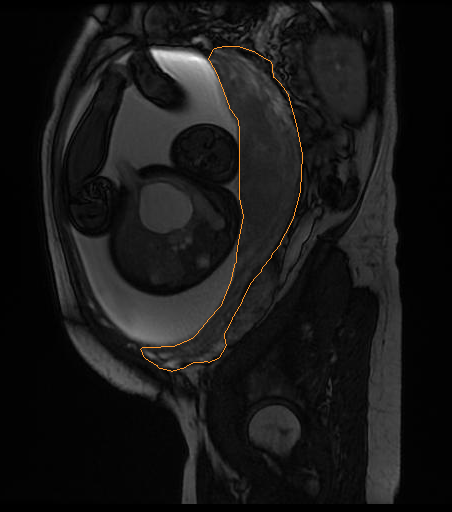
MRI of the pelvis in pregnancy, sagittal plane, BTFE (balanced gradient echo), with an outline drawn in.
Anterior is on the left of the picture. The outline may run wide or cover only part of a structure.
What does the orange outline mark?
The placenta accreta region of interest. It spans about 65% of the picture's height.